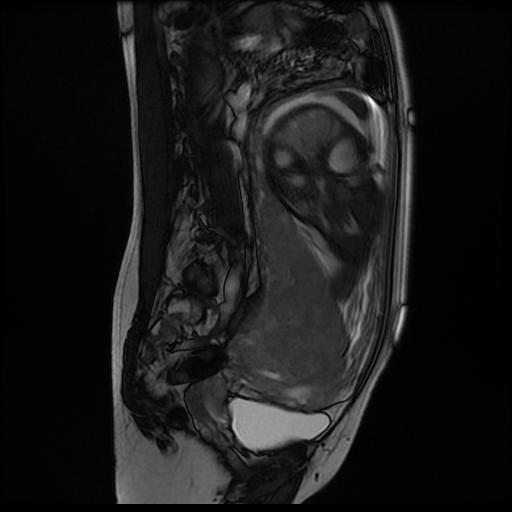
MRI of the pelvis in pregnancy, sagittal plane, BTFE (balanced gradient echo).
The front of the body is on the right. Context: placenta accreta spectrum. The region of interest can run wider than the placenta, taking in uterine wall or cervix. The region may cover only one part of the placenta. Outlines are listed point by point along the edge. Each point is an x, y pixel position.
Position of the placenta accreta region of interest: outline (268, 191) (253, 194) (260, 290) (228, 341) (230, 389) (258, 402) (321, 409) (336, 401) (346, 338) (310, 250).
The region takes up about 6% of the picture's area.